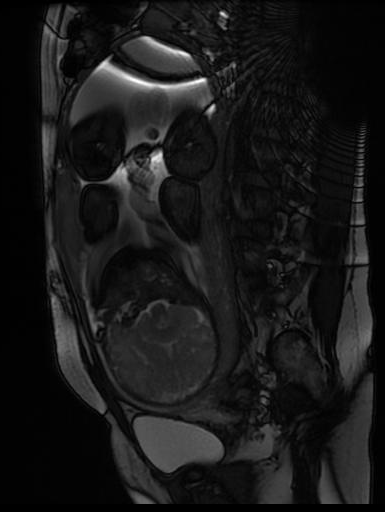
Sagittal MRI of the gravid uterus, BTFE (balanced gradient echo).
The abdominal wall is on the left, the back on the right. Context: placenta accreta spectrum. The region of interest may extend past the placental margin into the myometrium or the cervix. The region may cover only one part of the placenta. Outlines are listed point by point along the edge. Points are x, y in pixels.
The region of interest for placenta accreta spans about 55% of the picture's height.
{"region of interest for placenta accreta": "outline (219, 109) (231, 125) (223, 154) (220, 199) (237, 299) (240, 342) (231, 370) (213, 389) (219, 372) (221, 338) (206, 285) (202, 184) (220, 155) (214, 122)"}